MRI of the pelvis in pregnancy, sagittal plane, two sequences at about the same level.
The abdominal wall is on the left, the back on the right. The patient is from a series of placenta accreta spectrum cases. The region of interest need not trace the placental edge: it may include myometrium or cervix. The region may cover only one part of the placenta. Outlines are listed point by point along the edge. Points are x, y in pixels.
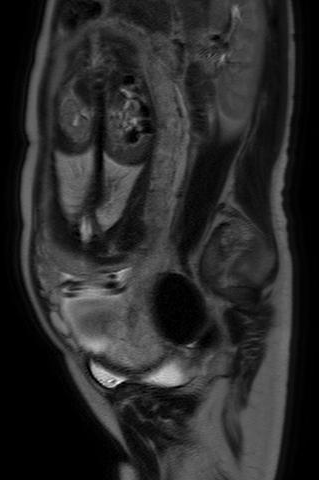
Image 1, single-shot turbo spin echo (ssh-TSE): placental region of interest, outline 150,44 155,45 174,77 183,105 188,152 170,212 166,249 143,295 143,308 165,360 136,371 114,367 102,357 122,343 130,290 149,234 150,203 161,159 162,114 152,82.
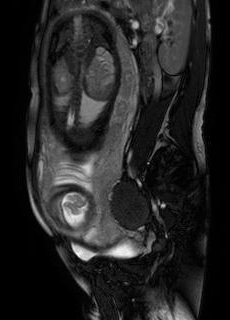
Image 2, balanced SSFP: region of interest, outline 118,29 135,63 138,88 134,115 125,143 120,174 111,185 107,199 109,215 116,225 116,239 98,247 85,240 97,222 93,192 95,166 106,142 109,126 120,95 123,70 117,53 116,36.